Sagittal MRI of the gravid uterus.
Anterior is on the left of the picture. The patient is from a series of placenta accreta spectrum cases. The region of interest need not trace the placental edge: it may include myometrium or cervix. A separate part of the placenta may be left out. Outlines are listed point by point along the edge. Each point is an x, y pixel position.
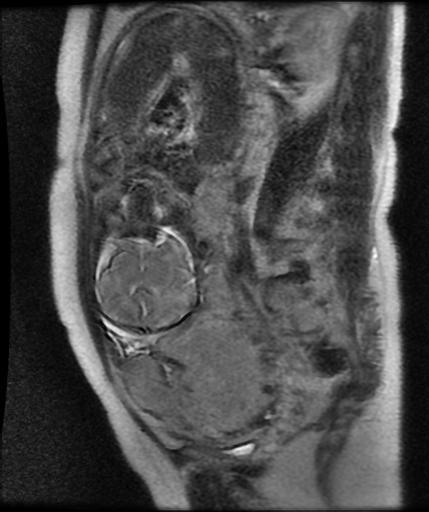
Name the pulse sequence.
Single-shot turbo spin echo (ssh-TSE).
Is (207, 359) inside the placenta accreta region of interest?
Yes.
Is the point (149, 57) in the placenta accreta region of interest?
No.
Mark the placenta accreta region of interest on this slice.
Placenta accreta region of interest: outline 223,170 232,175 228,256 268,352 276,413 255,437 222,447 176,435 153,419 135,400 118,362 135,350 154,360 167,334 198,310 208,241 199,231 197,202 202,183.